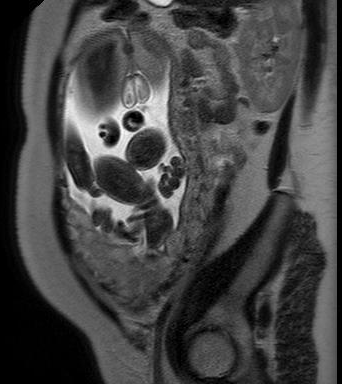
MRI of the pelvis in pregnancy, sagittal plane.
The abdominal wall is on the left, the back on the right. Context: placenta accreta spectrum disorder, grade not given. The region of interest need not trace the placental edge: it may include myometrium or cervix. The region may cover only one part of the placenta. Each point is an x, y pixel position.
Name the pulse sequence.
Single-shot turbo spin echo.
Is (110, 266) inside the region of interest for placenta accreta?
Yes, it lies within the region.
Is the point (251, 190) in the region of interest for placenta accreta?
No, it is outside.